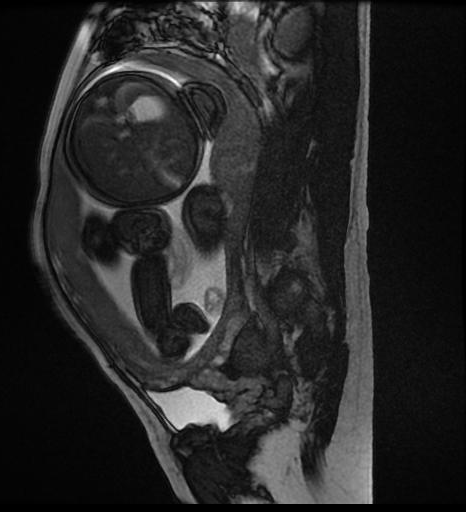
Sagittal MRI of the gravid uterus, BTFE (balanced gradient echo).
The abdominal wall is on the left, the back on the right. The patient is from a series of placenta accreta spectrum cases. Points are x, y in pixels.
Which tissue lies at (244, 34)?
Maternal bowel.
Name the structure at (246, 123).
Placenta.
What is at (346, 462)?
Subcutaneous fat.
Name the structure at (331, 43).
Paraspinal muscle.
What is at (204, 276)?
Amniotic fluid.